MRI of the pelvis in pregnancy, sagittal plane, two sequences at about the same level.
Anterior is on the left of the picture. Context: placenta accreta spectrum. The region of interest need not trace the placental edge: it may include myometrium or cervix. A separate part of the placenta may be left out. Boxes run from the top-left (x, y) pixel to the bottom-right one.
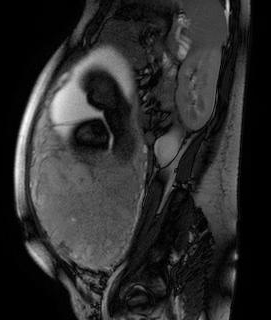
Image 1, balanced turbo field echo: placenta accreta region of interest, box (32, 141) to (144, 270).
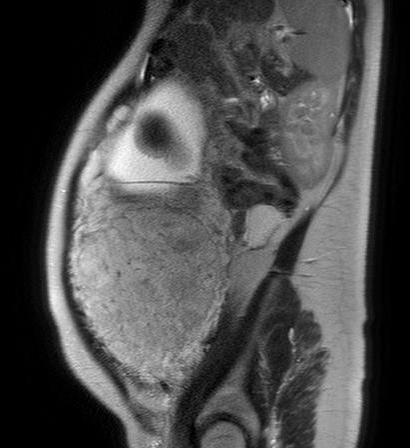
Image 2, single-shot fast spin echo: region of interest, box (70, 202) to (227, 387).